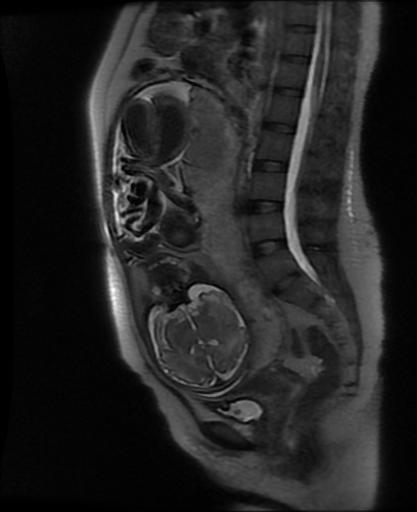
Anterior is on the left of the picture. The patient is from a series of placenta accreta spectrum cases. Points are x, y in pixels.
MRI of the pelvis in pregnancy, sagittal plane, single-shot turbo spin echo.
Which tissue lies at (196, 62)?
Maternal bowel.
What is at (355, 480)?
Subcutaneous fat.
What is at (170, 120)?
Fetal trunk.
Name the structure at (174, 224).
Fetal limb.
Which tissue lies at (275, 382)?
Cervix.